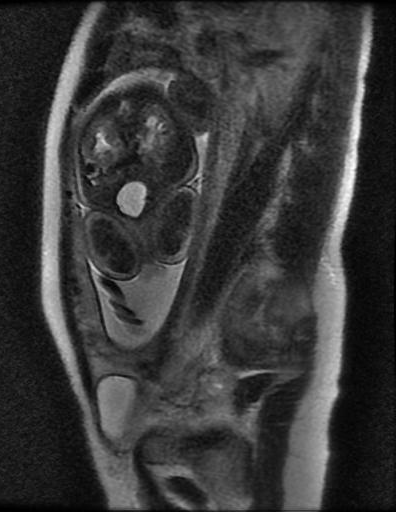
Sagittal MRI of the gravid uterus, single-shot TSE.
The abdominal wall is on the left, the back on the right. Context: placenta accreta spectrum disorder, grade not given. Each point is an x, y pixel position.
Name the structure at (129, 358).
Myometrium.
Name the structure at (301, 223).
Paraspinal muscle.
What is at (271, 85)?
Maternal kidney.
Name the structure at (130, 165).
Fetal trunk.
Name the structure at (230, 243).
Iliopsoas muscle.